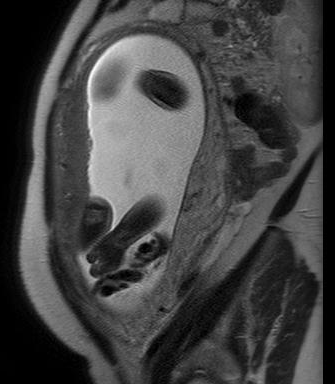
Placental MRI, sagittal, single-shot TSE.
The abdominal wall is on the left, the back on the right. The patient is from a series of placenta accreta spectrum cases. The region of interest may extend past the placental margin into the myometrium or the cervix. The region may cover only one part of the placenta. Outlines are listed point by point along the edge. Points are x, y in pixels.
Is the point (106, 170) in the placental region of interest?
No, it lies outside the region.
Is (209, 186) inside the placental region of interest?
Yes, it is inside.
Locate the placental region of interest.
Placental region of interest: outline (209, 127) (226, 151) (231, 165) (231, 189) (223, 221) (206, 240) (184, 278) (168, 295) (160, 297) (188, 177).